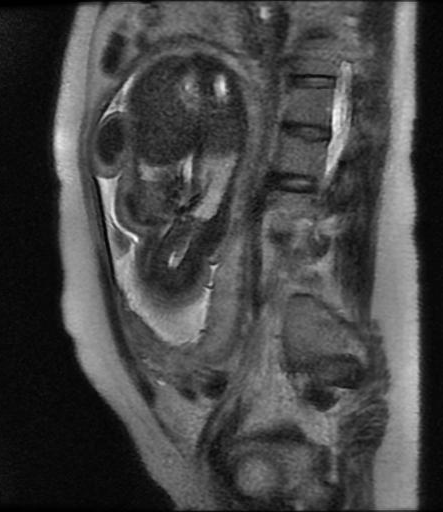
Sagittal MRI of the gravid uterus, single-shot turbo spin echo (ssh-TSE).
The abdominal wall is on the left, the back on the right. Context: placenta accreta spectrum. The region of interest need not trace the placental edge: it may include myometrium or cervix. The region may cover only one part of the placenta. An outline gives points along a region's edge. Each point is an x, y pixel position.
Region of interest for placenta accreta: outline (242, 78) (257, 95) (262, 128) (251, 175) (242, 298) (235, 340) (221, 363) (197, 375) (161, 378) (143, 363) (124, 325) (120, 299) (126, 311) (158, 340) (184, 348) (200, 339) (208, 324) (217, 272) (229, 256) (235, 228) (237, 193) (249, 122).
The region fills about 3% of the picture.